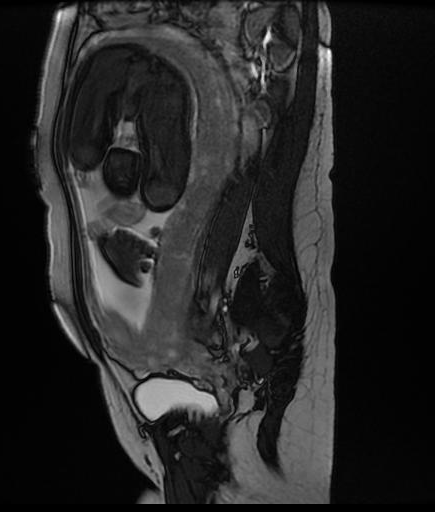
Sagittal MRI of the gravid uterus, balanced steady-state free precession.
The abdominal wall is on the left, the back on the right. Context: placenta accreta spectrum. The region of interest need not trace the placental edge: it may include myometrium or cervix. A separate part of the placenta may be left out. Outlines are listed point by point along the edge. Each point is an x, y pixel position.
At its thickest the placenta accreta region of interest measures about 15% of its long extent. It takes up about 7% of the picture's area.
Placenta accreta region of interest: outline 153,24 175,24 225,64 236,99 237,159 210,221 196,297 189,303 182,357 174,367 143,380 105,352 93,325 99,316 114,312 129,329 142,331 149,317 161,236 167,220 185,205 195,170 198,87 187,65 160,47 139,40 107,40 108,29.